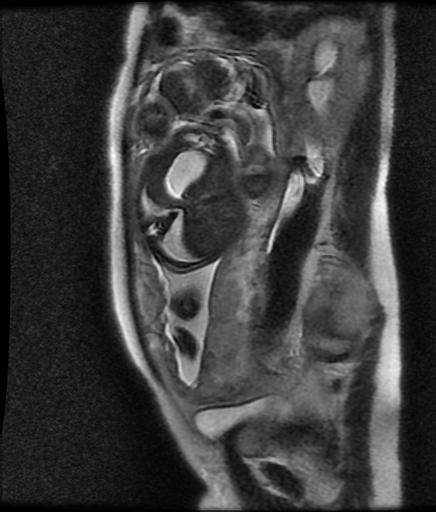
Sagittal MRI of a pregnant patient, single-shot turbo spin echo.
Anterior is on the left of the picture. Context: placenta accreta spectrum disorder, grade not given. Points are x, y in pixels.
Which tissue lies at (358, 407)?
Gluteal muscle.
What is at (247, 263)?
Placenta.
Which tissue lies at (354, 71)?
Maternal kidney.
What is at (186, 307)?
Umbilical cord.
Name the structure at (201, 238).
Fetal trunk.